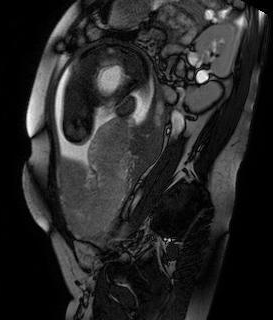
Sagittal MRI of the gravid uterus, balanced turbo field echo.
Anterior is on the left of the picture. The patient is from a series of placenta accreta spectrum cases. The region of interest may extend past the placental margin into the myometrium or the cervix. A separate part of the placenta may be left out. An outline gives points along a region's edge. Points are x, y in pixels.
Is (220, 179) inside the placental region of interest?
No.
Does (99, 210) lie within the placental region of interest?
Yes, it is inside.
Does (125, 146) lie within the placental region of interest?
Yes.
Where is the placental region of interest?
Placental region of interest: outline (148, 118) (155, 118) (160, 125) (162, 141) (154, 162) (135, 182) (102, 244) (76, 237) (67, 227) (61, 209) (56, 176) (59, 161) (66, 157) (83, 162) (83, 181) (93, 186) (97, 177) (88, 152) (98, 130) (115, 120) (132, 119) (138, 124).